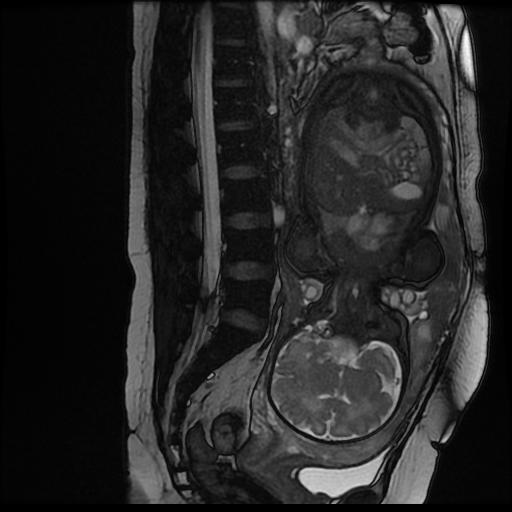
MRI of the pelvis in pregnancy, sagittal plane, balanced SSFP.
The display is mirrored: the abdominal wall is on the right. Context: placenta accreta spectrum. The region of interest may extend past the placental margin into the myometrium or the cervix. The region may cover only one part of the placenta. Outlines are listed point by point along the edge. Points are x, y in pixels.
The region of interest for placenta accreta spans about 55% of the picture's height.
Region of interest for placenta accreta: outline 445,180 442,190 442,230 448,246 447,263 442,279 432,292 423,319 414,323 403,401 388,427 376,436 342,447 306,444 273,420 265,411 261,397 256,391 255,421 240,453 240,465 249,471 271,473 291,464 327,468 362,464 375,457 398,436 425,384 438,347 454,316 464,280 464,240.